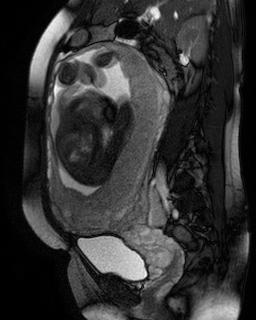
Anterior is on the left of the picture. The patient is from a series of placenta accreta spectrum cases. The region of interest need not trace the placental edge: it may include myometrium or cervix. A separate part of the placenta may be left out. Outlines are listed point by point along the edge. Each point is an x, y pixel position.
Placental MRI, sagittal, BTFE (balanced gradient echo).
Region of interest for placenta accreta: outline (110, 41) (125, 44) (144, 55) (165, 80) (172, 94) (171, 109) (152, 155) (151, 174) (147, 185) (155, 190) (167, 218) (162, 223) (162, 231) (173, 238) (183, 250) (181, 266) (165, 269) (151, 265) (117, 235) (84, 236) (68, 232) (49, 209) (47, 129) (59, 181) (65, 187) (87, 196) (105, 185) (135, 127) (131, 84) (119, 64) (119, 55) (105, 46).
The region spans about 70% of the picture's height. It fills about 15% of the picture.